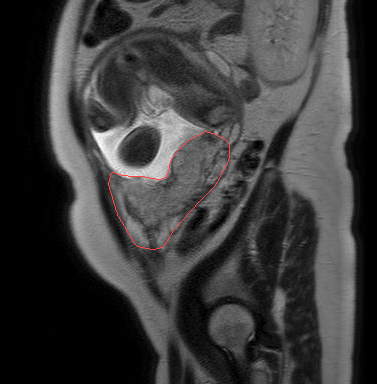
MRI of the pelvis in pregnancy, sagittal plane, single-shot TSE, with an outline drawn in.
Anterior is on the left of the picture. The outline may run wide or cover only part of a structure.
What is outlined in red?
The placenta accreta region of interest. It spans about 30% of the picture's height. At its thickest the region measures about 45% of its long extent.